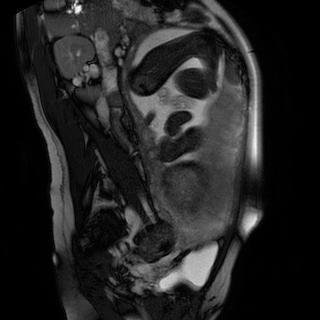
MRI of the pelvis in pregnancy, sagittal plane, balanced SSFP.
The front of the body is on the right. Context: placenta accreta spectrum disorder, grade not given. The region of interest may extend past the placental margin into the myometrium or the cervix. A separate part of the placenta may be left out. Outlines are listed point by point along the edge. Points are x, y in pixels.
Position of the placental region of interest: outline 226,83 210,108 212,118 200,150 210,177 209,200 194,217 176,222 182,246 196,245 226,232 234,212 243,166 245,101.
Measurements: The region spans about 50% of the picture's height. It takes up about 5% of the picture's area.